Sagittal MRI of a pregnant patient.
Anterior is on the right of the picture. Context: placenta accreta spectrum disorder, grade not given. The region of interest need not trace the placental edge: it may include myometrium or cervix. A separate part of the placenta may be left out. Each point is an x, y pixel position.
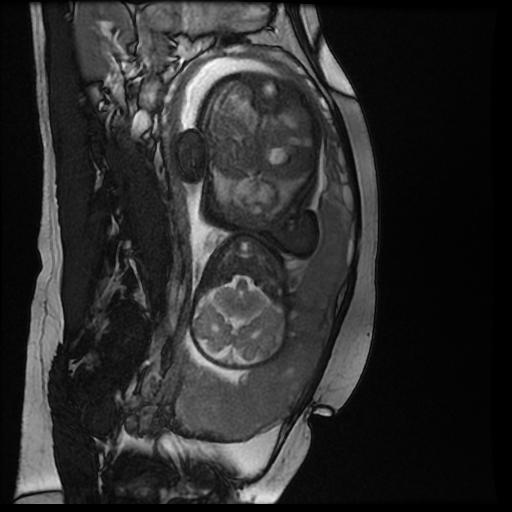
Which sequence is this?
Balanced turbo field echo.
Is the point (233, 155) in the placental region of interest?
No.
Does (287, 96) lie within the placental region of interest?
No, it lies outside the region.
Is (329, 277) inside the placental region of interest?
Yes.